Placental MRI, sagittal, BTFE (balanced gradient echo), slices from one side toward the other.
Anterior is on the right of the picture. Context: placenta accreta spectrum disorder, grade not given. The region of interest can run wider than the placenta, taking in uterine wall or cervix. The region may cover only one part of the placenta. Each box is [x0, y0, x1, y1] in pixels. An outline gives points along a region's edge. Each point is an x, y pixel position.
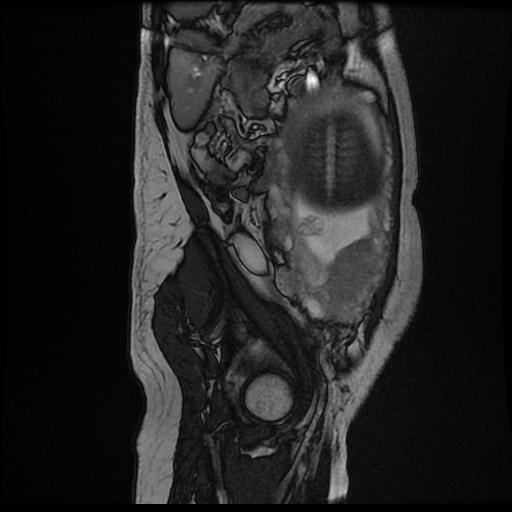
Image 1: region of interest for placenta accreta, box [294, 234, 383, 321].
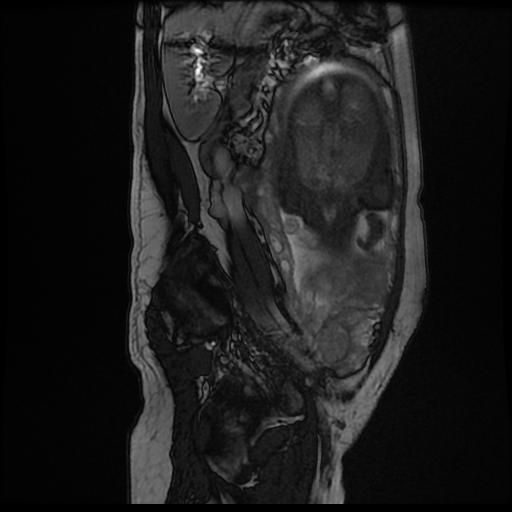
Image 2: region of interest, outline 383,255 360,269 333,304 305,308 294,298 304,338 329,373 351,373 368,353 388,289 388,257.
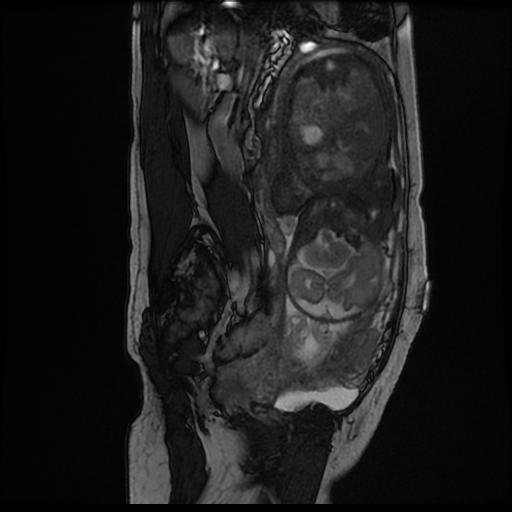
Image 3: region of interest, outline 395,276 374,304 352,321 321,362 306,366 295,356 281,335 281,325 249,356 233,365 225,377 232,391 250,399 260,399 268,398 278,390 314,390 327,385 350,387 358,384 383,354 386,321 397,299.
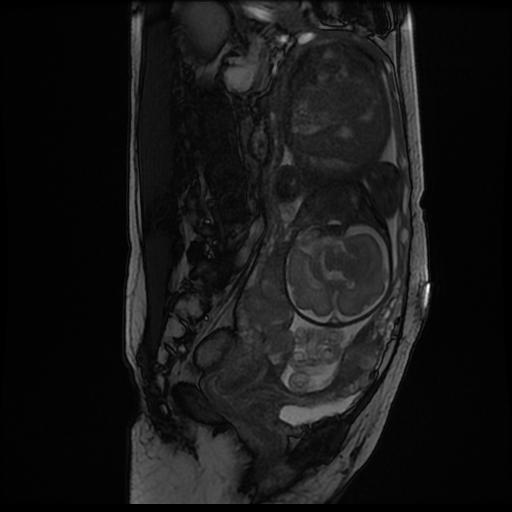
Image 4: region of interest, outline 274,213 270,213 229,344 206,378 213,397 237,409 320,404 372,385 379,357 401,319 410,222 403,229 397,280 368,329 348,349 325,386 305,395 289,390 279,376 293,337 288,328 290,309 281,293 282,230.
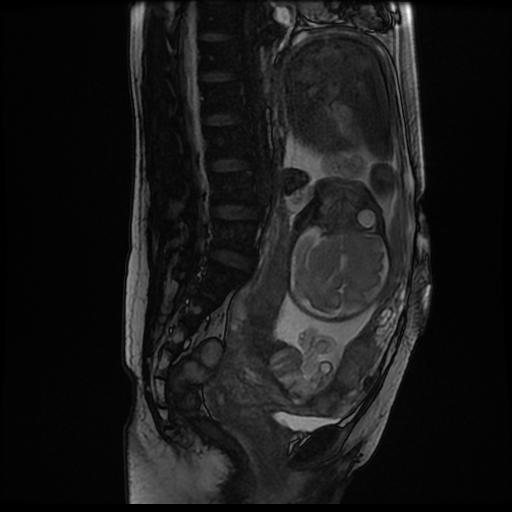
Image 5: region of interest, outline 399,193 388,287 330,384 317,394 295,363 297,352 275,336 289,246 289,208 279,198 258,262 226,313 210,381 219,410 286,409 341,420 372,390 399,318 405,278 409,209.
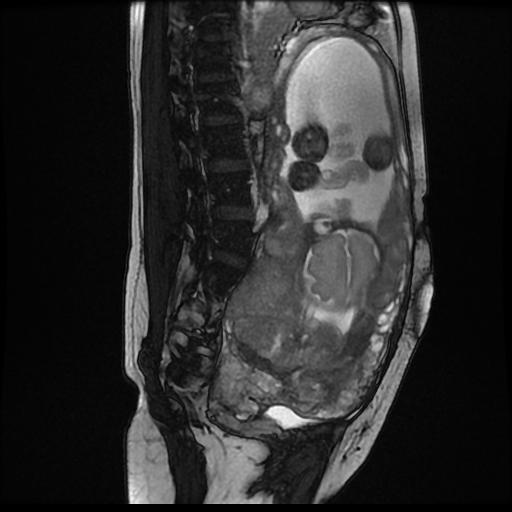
Image 6: region of interest, outline 397,176 376,238 378,280 347,333 301,317 306,237 290,197 275,190 269,219 224,313 209,384 216,406 251,418 271,405 328,418 362,404 385,355 410,259 405,188.
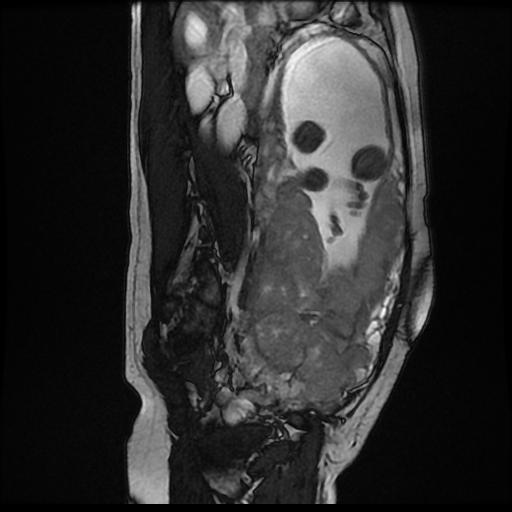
Image 7: region of interest, outline 278,97 256,163 256,254 234,327 234,351 250,379 278,404 322,407 357,389 373,369 398,276 399,200 389,171 367,217 355,273 333,270 326,284 314,217 283,161.
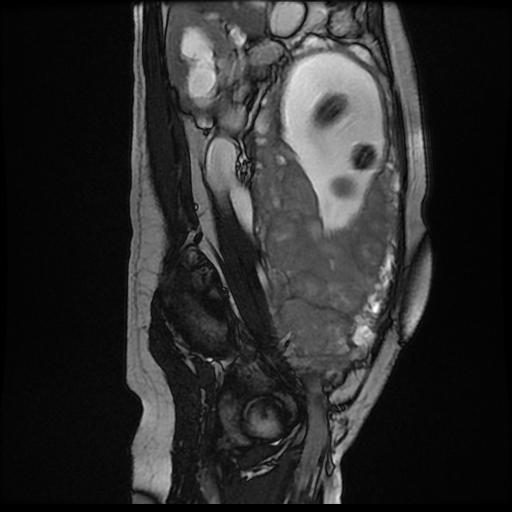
Image 8: region of interest, outline 260,96 250,196 268,234 279,331 294,361 314,374 345,369 365,355 386,299 397,180 392,150 351,225 324,235 316,188 285,154.
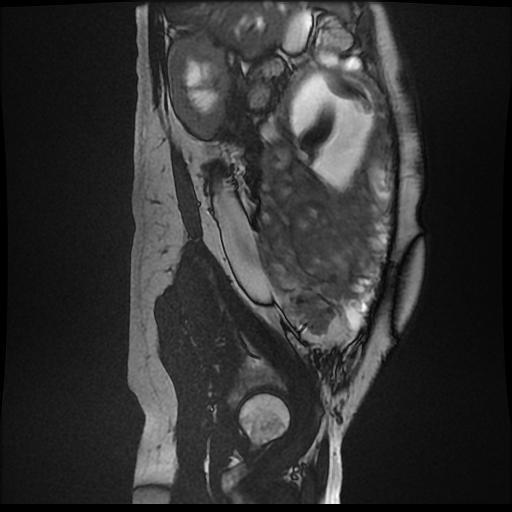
Image 9: region of interest, box [258, 108, 391, 342].